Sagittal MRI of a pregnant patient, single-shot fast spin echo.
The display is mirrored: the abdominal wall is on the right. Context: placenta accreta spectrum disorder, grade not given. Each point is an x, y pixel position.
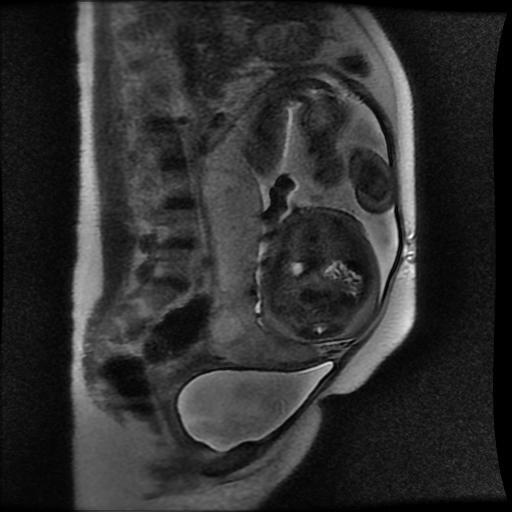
Position of the maternal bowel: (271, 36) and (226, 54).
Position of the subcutaneous fat: (387, 83) and (105, 468).
Position of the rectum or sigmoid colon: (178, 328).
Position of the cervix: (250, 342).
Position of the maternal bladder: (272, 398) and (214, 402).